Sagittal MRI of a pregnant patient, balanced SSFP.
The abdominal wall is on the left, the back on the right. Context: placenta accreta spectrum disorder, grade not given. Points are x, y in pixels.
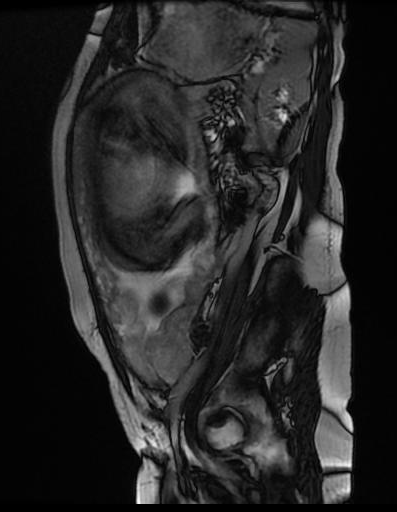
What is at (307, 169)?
Paraspinal muscle.
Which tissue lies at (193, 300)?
Placenta.
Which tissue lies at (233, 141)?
Maternal bowel.
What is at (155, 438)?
Subcutaneous fat.
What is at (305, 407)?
Gluteal muscle.